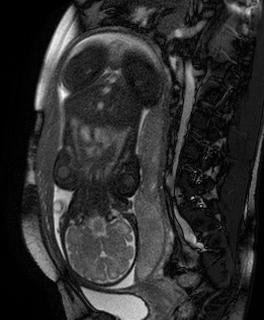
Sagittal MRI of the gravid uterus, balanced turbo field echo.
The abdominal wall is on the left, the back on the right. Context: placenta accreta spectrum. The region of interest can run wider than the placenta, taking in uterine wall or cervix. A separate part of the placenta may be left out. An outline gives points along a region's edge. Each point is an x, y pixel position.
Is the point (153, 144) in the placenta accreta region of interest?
Yes, it lies within the region.
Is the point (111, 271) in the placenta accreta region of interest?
No, it lies outside the region.
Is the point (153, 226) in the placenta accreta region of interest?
Yes, it is inside.
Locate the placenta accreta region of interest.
Placenta accreta region of interest: outline 167,95 163,192 174,243 158,275 183,292 165,312 139,291 135,277 141,250 136,214 136,198 143,180 141,129 148,113.